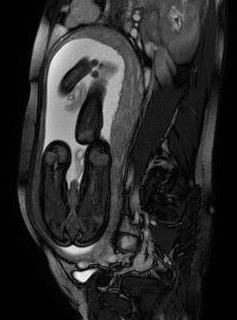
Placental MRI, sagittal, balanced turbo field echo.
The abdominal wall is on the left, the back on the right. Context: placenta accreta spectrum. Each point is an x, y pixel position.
{"maternal bowel": "(83, 15)", "amniotic fluid": "(66, 56) and (110, 101)", "fetal limb": "(96, 143) and (55, 210)", "pubic bone": "(102, 278)"}